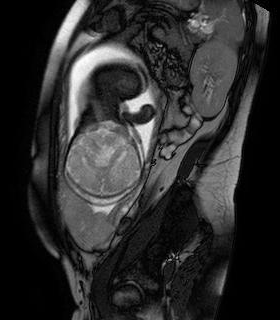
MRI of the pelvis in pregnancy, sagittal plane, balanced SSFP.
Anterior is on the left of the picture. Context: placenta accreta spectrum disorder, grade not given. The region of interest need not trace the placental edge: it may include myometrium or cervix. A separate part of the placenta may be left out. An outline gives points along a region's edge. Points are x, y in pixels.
The placental region of interest is at most about 40% as thick as it is long. It takes up about 3% of the picture's area.
Placental region of interest: outline 61,169 65,182 93,213 102,213 108,216 116,207 134,199 120,221 114,238 107,249 94,249 92,251 83,249 70,238 61,221 56,192.